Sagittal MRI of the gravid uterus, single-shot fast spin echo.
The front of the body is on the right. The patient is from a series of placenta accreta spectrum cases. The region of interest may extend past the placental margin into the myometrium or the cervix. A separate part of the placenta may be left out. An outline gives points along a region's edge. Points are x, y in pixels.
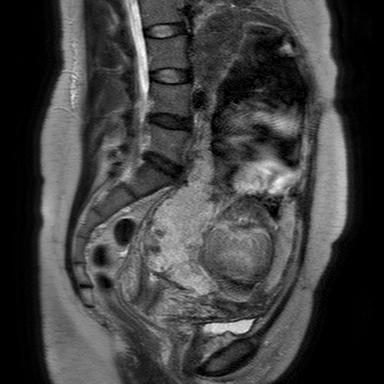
Placental region of interest: outline 203,118 181,182 144,219 121,268 119,284 125,302 147,319 193,323 252,318 266,310 281,288 294,250 298,202 286,200 279,213 275,258 260,287 247,299 236,300 212,285 197,255 213,207 210,129.
The region fills about 10% of the picture.